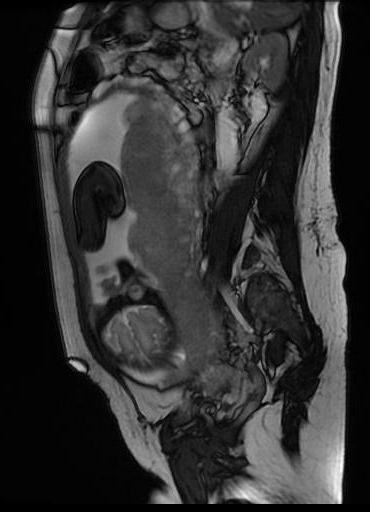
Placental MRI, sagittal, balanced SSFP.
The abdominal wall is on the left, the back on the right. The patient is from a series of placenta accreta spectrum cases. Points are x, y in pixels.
Maternal bowel: (102, 29) and (224, 81).
Amniotic fluid: (87, 137).
Placenta: (141, 139).
Iliopsoas muscle: (223, 241).
Subcutaneous fat: (314, 249) and (321, 449).
Gluteal muscle: (297, 385).
Maternal bladder: (153, 406).